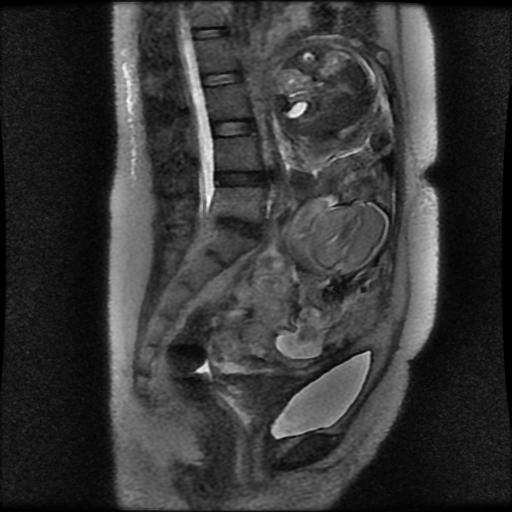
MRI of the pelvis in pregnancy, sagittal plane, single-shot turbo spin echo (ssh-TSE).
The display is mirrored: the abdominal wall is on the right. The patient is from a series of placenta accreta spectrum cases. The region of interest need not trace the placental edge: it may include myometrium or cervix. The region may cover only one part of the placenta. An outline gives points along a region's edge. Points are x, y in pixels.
Position of the placenta accreta region of interest: outline (281, 184) (269, 232) (224, 299) (207, 345) (224, 395) (241, 406) (266, 408) (283, 398) (371, 326) (387, 304) (386, 249) (362, 300) (337, 320) (319, 353) (304, 360) (277, 353) (274, 341) (291, 325) (294, 296) (294, 276) (279, 246) (287, 209).
- The region takes up about 5% of the picture's area.
- It spans about 45% of the picture's height.